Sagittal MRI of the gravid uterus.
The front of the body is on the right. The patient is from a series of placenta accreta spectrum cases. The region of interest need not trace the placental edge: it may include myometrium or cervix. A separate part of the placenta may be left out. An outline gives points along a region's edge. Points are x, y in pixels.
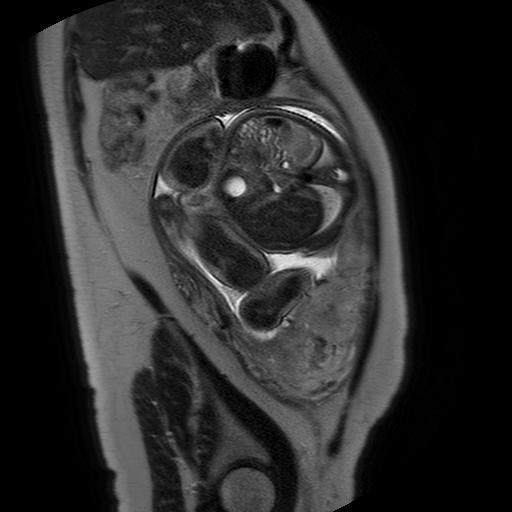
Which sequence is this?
Single-shot fast spin echo.
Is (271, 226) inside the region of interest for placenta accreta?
No, it is outside.
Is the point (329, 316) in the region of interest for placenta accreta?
Yes.
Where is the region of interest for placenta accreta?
Region of interest for placenta accreta: outline (364, 203) (350, 220) (340, 271) (308, 294) (273, 341) (255, 341) (231, 314) (229, 344) (280, 402) (307, 404) (329, 395) (362, 344) (374, 255) (373, 216).